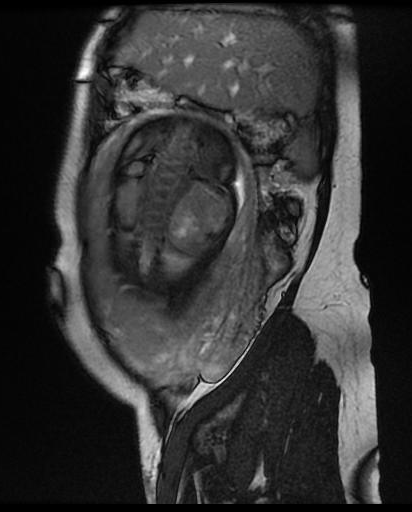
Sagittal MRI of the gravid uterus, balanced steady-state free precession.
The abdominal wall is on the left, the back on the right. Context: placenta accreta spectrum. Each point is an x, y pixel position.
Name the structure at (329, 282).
Subcutaneous fat.
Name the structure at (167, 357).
Placenta.
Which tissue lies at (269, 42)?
Maternal liver.
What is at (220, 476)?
Hip or thigh muscle.